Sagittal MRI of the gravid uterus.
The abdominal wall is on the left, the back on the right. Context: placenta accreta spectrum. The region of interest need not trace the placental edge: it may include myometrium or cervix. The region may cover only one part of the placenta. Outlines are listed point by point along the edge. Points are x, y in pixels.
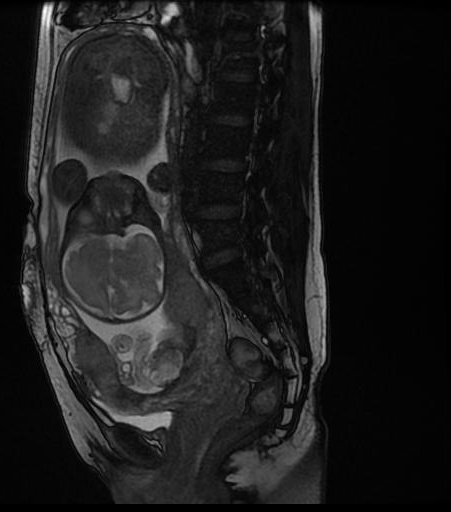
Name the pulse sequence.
BTFE (balanced gradient echo).
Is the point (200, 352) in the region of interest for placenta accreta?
Yes, it is inside.
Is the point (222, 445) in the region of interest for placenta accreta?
No.
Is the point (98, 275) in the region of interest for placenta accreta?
No.
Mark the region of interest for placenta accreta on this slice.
Region of interest for placenta accreta: outline 173,201 219,307 232,369 231,385 215,404 119,413 90,399 67,364 67,347 48,314 45,251 50,203 57,237 57,276 65,298 79,321 103,341 114,369 135,390 149,396 166,386 153,378 152,362 165,344 179,335 163,314 164,263.